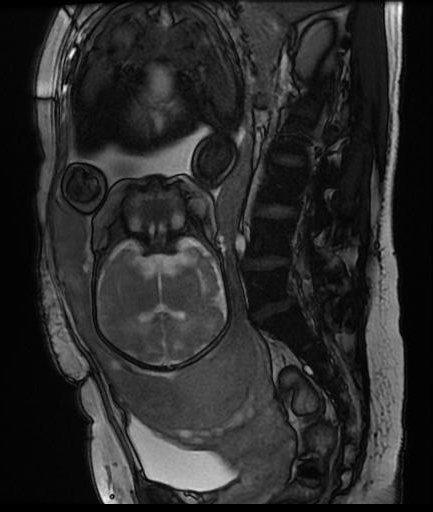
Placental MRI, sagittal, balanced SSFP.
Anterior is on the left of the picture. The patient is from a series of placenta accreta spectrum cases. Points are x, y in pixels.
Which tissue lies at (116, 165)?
Amniotic fluid.
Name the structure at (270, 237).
Maternal vertebral body.
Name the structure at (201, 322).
Fetal brain.
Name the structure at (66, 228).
Placenta.
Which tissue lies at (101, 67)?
Fetal trunk.